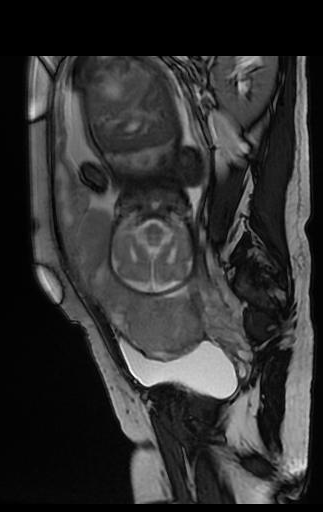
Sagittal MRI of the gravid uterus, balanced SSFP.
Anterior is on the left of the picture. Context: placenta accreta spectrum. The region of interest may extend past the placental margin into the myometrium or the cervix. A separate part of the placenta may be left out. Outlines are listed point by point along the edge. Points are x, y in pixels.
Position of the region of interest for placenta accreta: outline 62,159 87,190 85,209 111,215 107,259 110,271 124,288 148,299 182,295 194,288 202,270 227,287 245,323 249,369 244,379 222,350 207,339 193,352 168,361 141,355 128,344 66,258 54,179 55,164.
- The region spans about 45% of the picture's height.